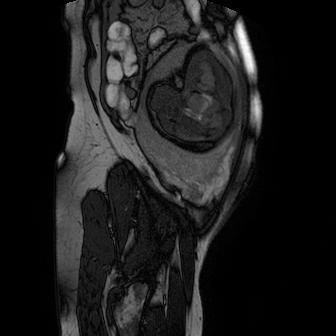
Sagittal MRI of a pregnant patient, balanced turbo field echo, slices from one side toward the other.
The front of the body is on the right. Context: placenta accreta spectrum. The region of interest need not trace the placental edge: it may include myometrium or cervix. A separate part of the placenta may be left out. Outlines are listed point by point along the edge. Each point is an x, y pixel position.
Image 1: placental region of interest, outline 143,92 135,137 164,188 176,188 194,205 209,204 225,188 235,162 240,121 212,152 182,150 150,129.
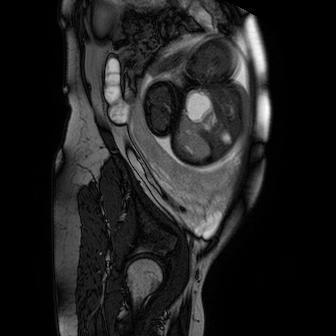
Image 2: region of interest, outline 138,92 133,114 126,126 129,134 163,196 189,230 207,239 221,220 235,188 243,146 227,165 214,172 184,168 152,138 145,124.
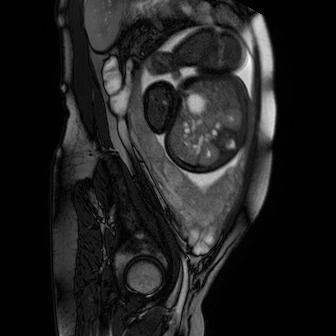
Image 3: region of interest, outline 140,69 128,110 134,144 154,174 178,235 195,255 203,254 214,247 226,224 243,170 243,155 239,165 230,168 207,193 187,179 169,163 142,114.
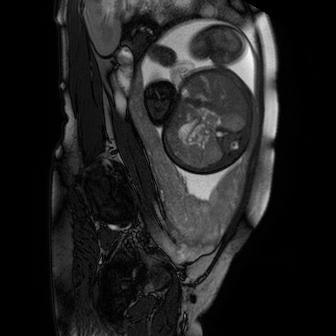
Image 4: region of interest, outline 138,69 127,106 148,156 167,225 180,245 216,244 234,212 245,183 246,154 237,167 223,177 208,201 188,195 177,172 166,160 145,113.
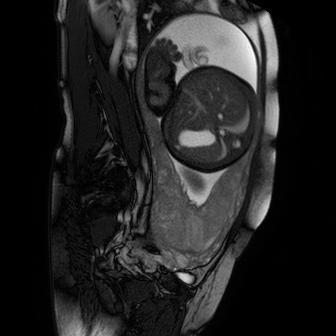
Image 5: region of interest, outline 139,90 138,95 141,117 151,152 153,190 150,213 150,227 156,248 170,265 180,268 193,268 203,265 215,254 225,238 245,197 250,164 254,151 257,126 255,141 249,152 222,176 205,208 192,208 173,172 173,168 170,162 165,155 158,123 146,111.
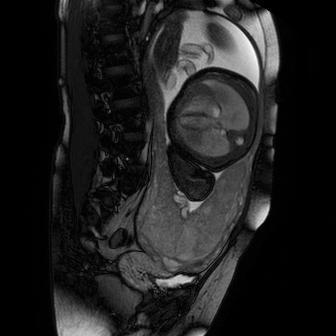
Image 6: region of interest, outline 155,105 151,171 136,210 136,235 156,266 193,275 208,267 230,237 245,207 251,162 245,159 235,165 210,198 184,219 171,199 164,163 164,125.
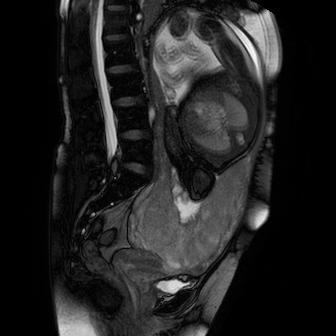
Image 7: region of interest, outline 153,74 156,170 153,182 140,191 132,206 127,231 136,250 118,249 112,257 116,271 132,282 205,273 237,226 249,187 248,159 244,158 219,177 195,219 180,226 161,146 164,99.
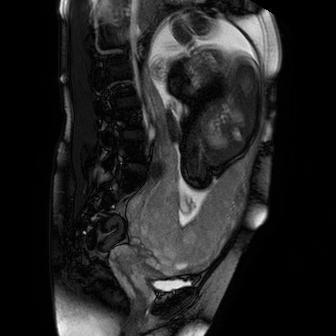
Image 8: region of interest, outline 145,66 145,100 156,126 156,140 148,159 149,175 127,203 128,242 111,248 109,255 116,276 130,281 190,276 210,266 236,228 258,141 231,165 206,197 202,214 182,228 177,218 175,158 162,105.
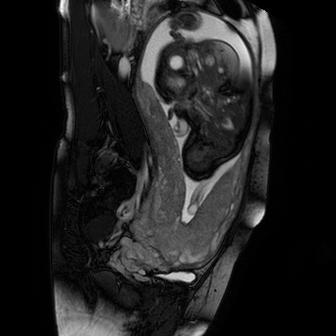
Image 9: region of interest, outline 136,73 133,94 154,151 154,173 133,233 146,250 169,267 195,268 214,255 236,217 251,139 232,170 185,225 180,221 183,181 176,144 154,92.
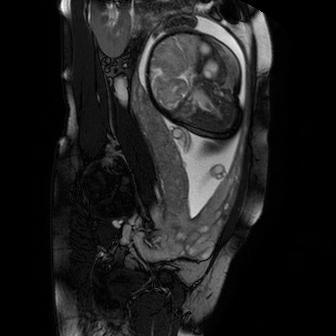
Image 10: region of interest, outline 135,70 130,106 153,153 163,226 177,252 194,258 206,258 232,206 240,176 244,127 226,179 206,209 192,220 187,215 187,177 181,160 142,89.
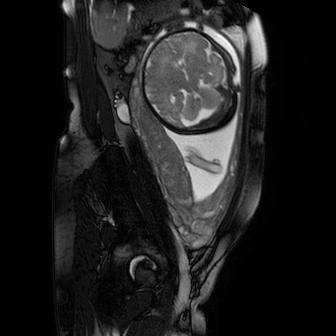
Image 11: region of interest, outline 134,71 129,91 135,132 148,154 170,206 170,213 175,214 192,202 187,170 174,142 147,110.
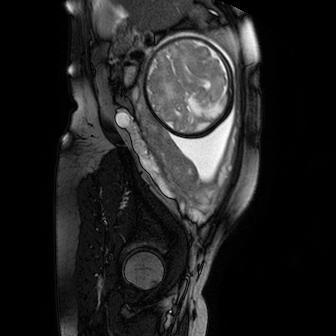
Image 12: region of interest, outline 137,82 135,112 144,141 185,212 196,187 195,167 149,115 142,102.